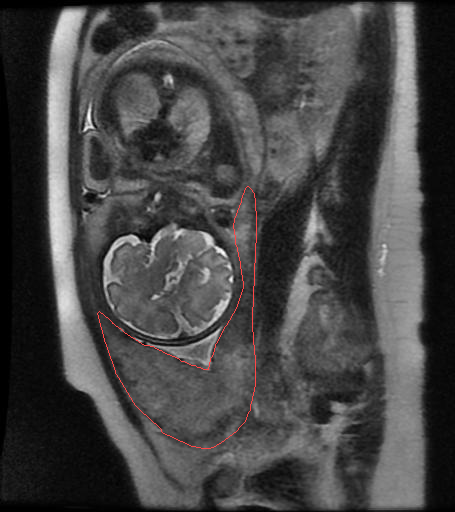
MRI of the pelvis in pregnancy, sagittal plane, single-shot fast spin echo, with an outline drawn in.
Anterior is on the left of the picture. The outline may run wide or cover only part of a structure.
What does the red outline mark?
The placental region of interest. It takes up about 6% of the picture's area. From top to bottom the region covers roughly 50% of the picture.